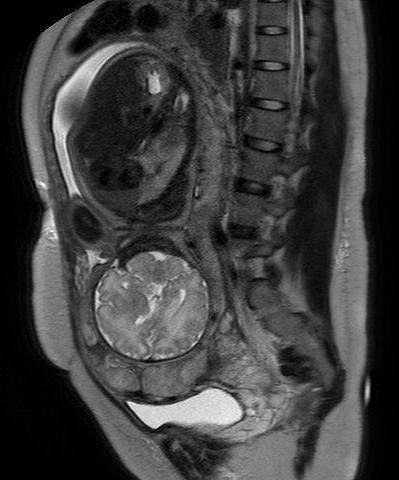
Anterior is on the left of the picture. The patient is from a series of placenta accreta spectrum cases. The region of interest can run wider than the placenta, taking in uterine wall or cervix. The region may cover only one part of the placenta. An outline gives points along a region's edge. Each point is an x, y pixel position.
Placental MRI, sagittal, single-shot turbo spin echo (ssh-TSE).
Position of the region of interest for placenta accreta: outline 200,72 212,89 224,124 227,160 222,212 212,229 221,276 249,348 248,375 235,387 215,385 180,399 162,400 117,391 91,362 75,314 76,257 80,249 87,263 86,293 93,332 118,361 143,366 166,364 195,352 205,340 213,318 214,288 210,274 186,241 199,197 203,155 205,101.
Measurements: The region spans about 70% of the picture's height. It fills about 7% of the picture.